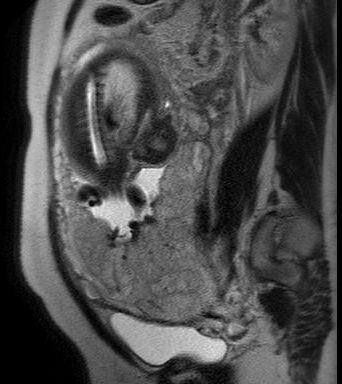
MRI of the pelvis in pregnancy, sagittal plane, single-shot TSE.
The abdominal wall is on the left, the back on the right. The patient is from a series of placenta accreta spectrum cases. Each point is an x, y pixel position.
Position of the maternal kidney: (273, 32).
Position of the maternal bowel: (164, 35) and (226, 81).
Position of the fetal trunk: (119, 82).
Position of the iliopsoas muscle: (237, 185).
Position of the placenta: (189, 230) and (147, 306).
Position of the subcutaneous fat: (41, 260).
Position of the maternal bladder: (208, 349).